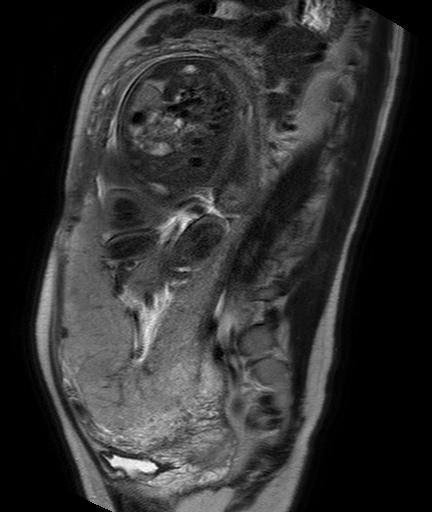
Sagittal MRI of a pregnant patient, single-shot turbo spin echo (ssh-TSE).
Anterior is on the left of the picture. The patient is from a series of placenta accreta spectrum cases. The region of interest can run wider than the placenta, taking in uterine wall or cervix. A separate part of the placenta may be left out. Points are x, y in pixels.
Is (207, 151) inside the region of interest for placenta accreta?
No.
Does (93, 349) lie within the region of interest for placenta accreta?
Yes, it is inside.
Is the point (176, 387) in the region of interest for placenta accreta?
Yes, it is inside.